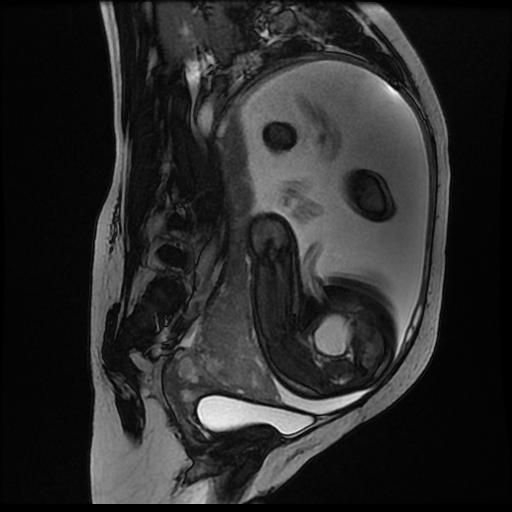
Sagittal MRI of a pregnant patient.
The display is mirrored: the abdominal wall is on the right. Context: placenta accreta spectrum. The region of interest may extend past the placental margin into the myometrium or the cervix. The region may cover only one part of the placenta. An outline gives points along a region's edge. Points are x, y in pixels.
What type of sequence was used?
Balanced steady-state free precession.
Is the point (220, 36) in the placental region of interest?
No, it is outside.
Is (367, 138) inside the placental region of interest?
No.
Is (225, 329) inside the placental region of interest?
Yes, it lies within the region.
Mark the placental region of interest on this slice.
Placental region of interest: outline (229, 104) (214, 141) (224, 172) (229, 233) (224, 268) (199, 325) (197, 342) (177, 348) (163, 375) (172, 406) (184, 413) (208, 392) (282, 405) (249, 338) (244, 243) (252, 188) (235, 112).